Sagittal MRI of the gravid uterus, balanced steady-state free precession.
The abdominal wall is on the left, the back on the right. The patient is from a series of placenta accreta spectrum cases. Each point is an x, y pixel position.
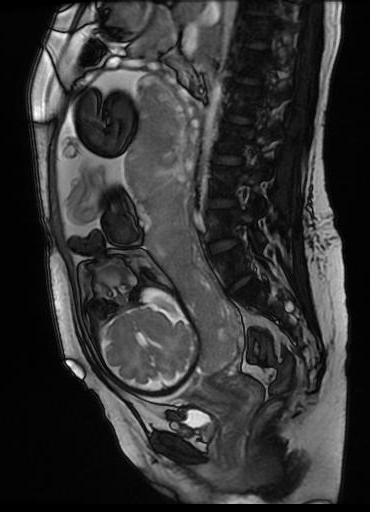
Maternal vertebral body: (259, 30).
Placenta: (152, 189).
Fetal brain: (121, 331).
Rectum or sigmoid colon: (263, 347).
Cervix: (228, 397).